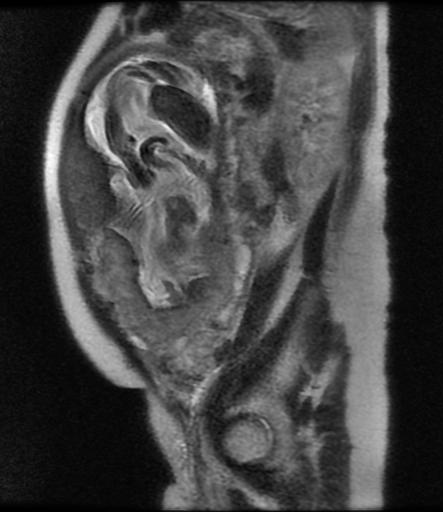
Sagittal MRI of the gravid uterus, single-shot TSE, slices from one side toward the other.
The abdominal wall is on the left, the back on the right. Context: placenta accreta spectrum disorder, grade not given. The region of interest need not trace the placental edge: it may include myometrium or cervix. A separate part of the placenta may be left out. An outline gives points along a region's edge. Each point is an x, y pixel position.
Image 1: placental region of interest, outline 232,176 251,250 252,277 234,327 213,352 209,373 201,380 177,379 121,332 90,276 89,245 105,225 129,244 134,281 145,302 157,309 188,308 209,288 198,236 220,199 225,180.
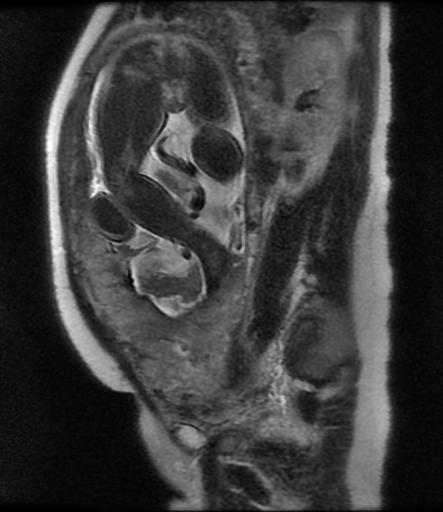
Image 2: region of interest, outline 77,198 126,286 173,319 206,303 225,284 230,261 241,260 244,313 224,394 213,403 195,410 168,403 95,320 77,282 70,243 69,206.
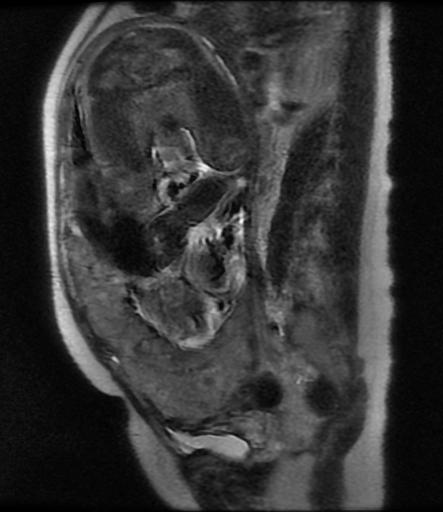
Image 3: region of interest, outline 69,226 153,330 181,351 200,351 213,341 251,286 252,371 245,395 225,416 205,428 177,429 149,411 74,309 62,253.
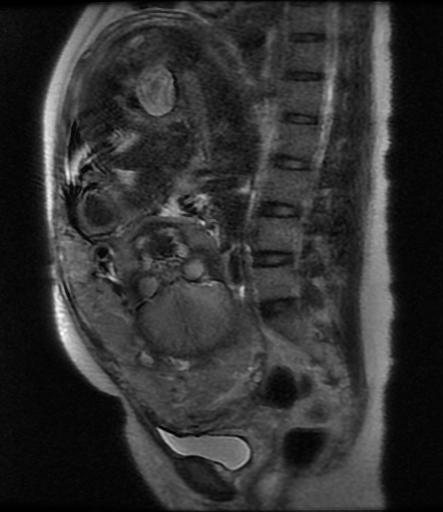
Image 4: region of interest, outline 63,225 88,245 132,335 142,343 133,356 143,366 183,371 224,354 238,337 248,290 264,344 258,394 275,422 273,434 228,437 201,432 181,436 160,426 112,369 71,308 60,273.
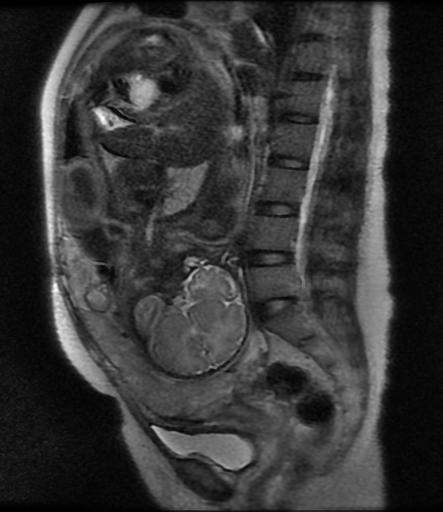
Image 5: region of interest, outline 60,234 98,262 99,281 131,350 170,385 225,373 240,362 257,331 264,332 269,353 260,373 289,412 289,430 273,440 236,429 193,432 162,427 144,414 74,315 58,268.
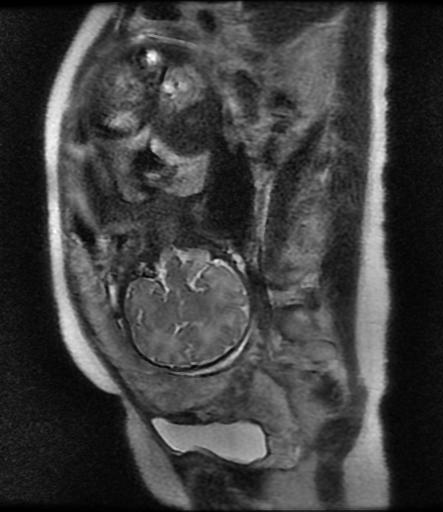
Image 6: region of interest, outline 69,235 88,253 121,343 148,367 208,377 236,362 255,327 259,328 262,347 258,366 286,388 290,425 263,430 259,424 242,420 173,421 136,398 80,314 67,250.
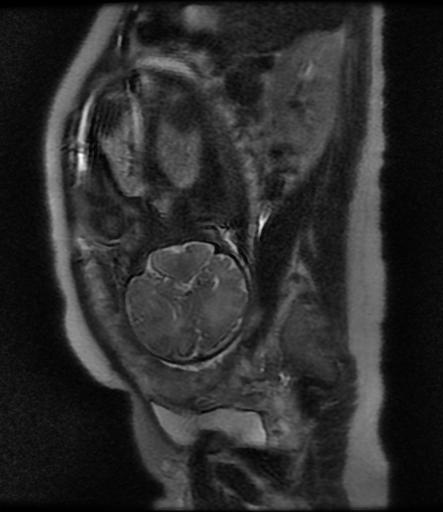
Image 7: region of interest, outline 92,256 107,272 121,327 157,363 174,371 206,371 225,362 242,344 253,367 240,393 228,404 201,411 181,411 148,400 107,345 90,307 79,263.